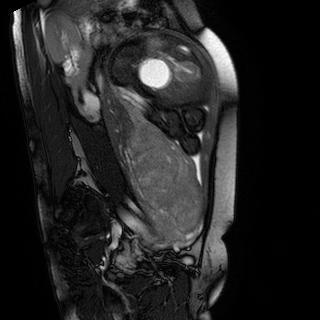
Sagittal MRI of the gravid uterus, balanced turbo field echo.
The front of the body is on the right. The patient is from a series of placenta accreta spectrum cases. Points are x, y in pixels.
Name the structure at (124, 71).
Fetal trunk.
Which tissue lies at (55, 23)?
Maternal kidney.
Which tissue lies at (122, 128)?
Placenta.
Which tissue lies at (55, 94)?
Paraspinal muscle.
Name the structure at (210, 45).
Subcutaneous fat.